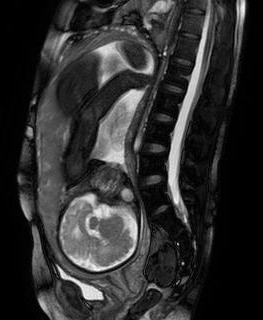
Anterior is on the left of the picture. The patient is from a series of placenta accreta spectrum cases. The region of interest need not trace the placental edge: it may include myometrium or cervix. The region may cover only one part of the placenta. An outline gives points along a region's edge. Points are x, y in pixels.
Sagittal MRI of a pregnant patient, balanced steady-state free precession.
Position of the placenta accreta region of interest: outline 54,76 54,99 65,119 65,132 59,154 60,194 54,221 54,241 63,259 79,271 112,274 137,258 142,280 138,290 128,299 117,300 94,285 66,274 54,255 43,225 37,194 36,115 40,97.
The region fills about 6% of the picture. At its thickest the region measures about 15% of its long extent.